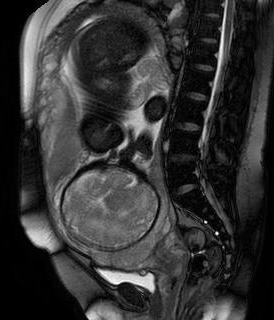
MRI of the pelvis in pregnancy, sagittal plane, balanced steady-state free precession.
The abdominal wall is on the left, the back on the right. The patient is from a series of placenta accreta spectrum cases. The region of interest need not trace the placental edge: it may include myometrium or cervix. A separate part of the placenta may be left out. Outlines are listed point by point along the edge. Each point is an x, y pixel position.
Placenta accreta region of interest: outline 69,92 79,148 73,162 53,184 63,228 75,243 87,250 107,254 129,249 142,241 153,229 160,214 161,196 151,178 151,163 160,136 163,178 174,212 173,233 187,251 175,273 162,273 154,266 124,270 104,265 61,237 50,212 42,156 55,123 59,103.
- The region fills about 7% of the picture.